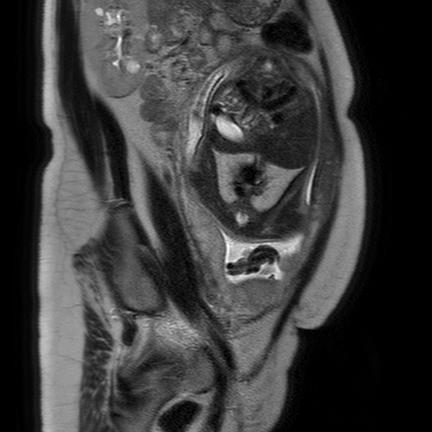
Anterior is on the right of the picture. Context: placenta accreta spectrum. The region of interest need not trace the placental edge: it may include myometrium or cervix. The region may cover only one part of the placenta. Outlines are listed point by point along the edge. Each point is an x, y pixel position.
Sagittal MRI of the gravid uterus, single-shot fast spin echo, slices from one side toward the other.
Image 1: placenta accreta region of interest, outline 179,188 181,211 214,279 207,293 224,320 237,324 278,302 297,272 302,255 283,258 288,273 281,281 235,285 222,275 224,241 218,229 208,212.
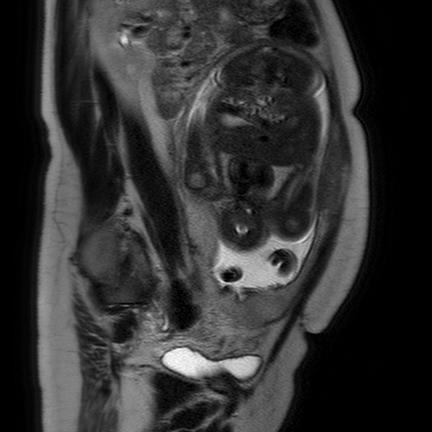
Image 2: region of interest, outline 181,194 202,297 201,318 221,333 247,336 290,308 318,257 323,234 322,212 317,234 301,274 283,289 261,292 252,299 237,301 233,293 217,290 207,266 217,235 208,213.
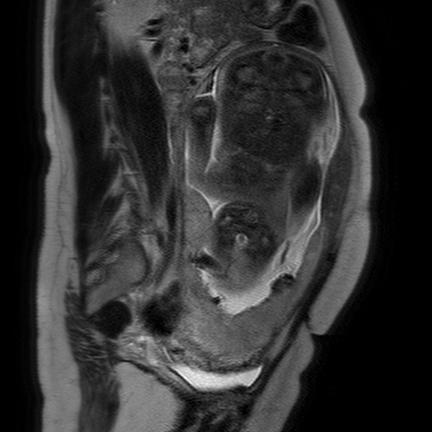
Image 3: region of interest, outline 185,183 179,184 183,211 181,321 171,341 170,354 178,363 208,374 254,368 267,344 298,306 323,254 325,218 308,242 297,282 259,306 229,316 200,289 193,263 197,251 211,240 211,234 206,202.
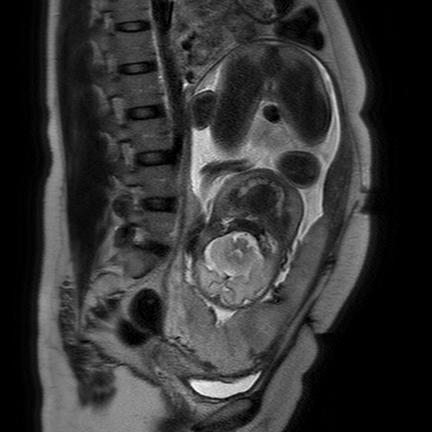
Image 4: region of interest, outline 185,191 178,243 164,284 168,339 153,339 146,345 148,355 152,364 170,377 230,375 251,369 296,315 320,274 333,244 327,215 306,233 301,252 278,297 246,308 214,327 212,315 182,279 185,240 201,207 196,197.
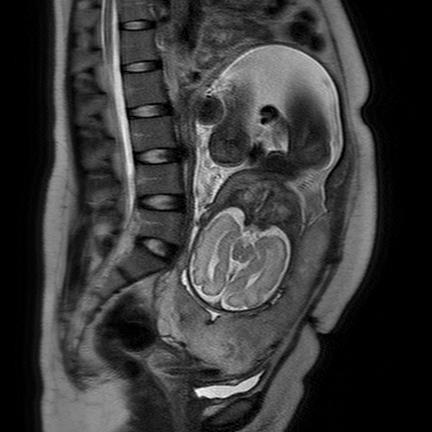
Image 5: region of interest, outline 328,207 301,239 277,303 261,312 223,314 210,321 184,290 180,269 176,265 164,271 156,280 154,298 163,340 172,345 148,352 149,366 176,382 208,381 245,374 266,360 330,257 333,215.
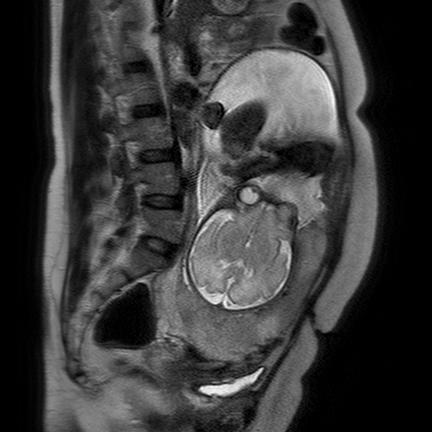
Image 6: region of interest, outline 327,213 301,230 295,275 271,306 239,315 220,312 183,287 175,262 161,272 153,289 159,326 146,349 154,364 174,379 220,378 255,368 286,332 318,276 326,252.
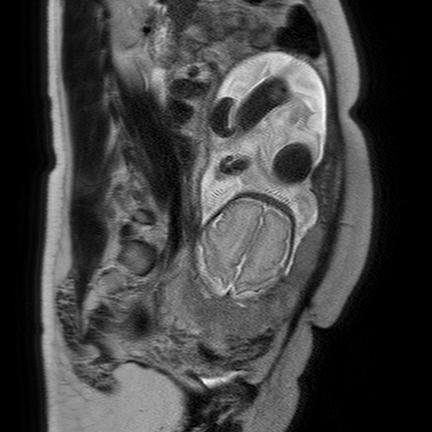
Image 7: region of interest, outline 317,222 305,236 283,284 242,306 206,300 199,294 191,275 188,239 174,255 161,281 159,318 166,333 176,336 157,349 157,353 196,371 248,360 267,345 294,307 327,243 329,229.